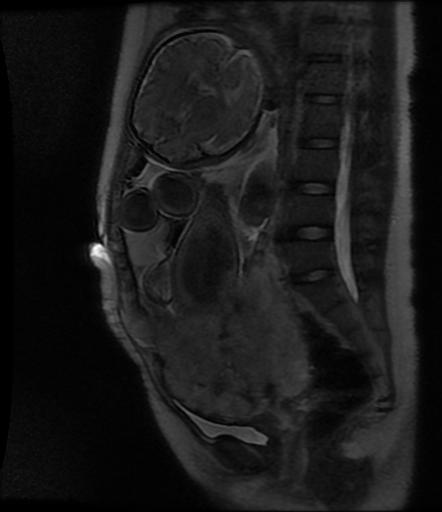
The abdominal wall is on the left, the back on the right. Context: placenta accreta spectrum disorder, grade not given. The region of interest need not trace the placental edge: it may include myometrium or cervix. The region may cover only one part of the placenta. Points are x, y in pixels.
MRI of the pelvis in pregnancy, sagittal plane.
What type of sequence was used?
Single-shot fast spin echo.
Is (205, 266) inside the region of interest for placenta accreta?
No, it is outside.
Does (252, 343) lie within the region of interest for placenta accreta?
Yes, it is inside.
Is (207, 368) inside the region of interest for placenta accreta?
Yes, it is inside.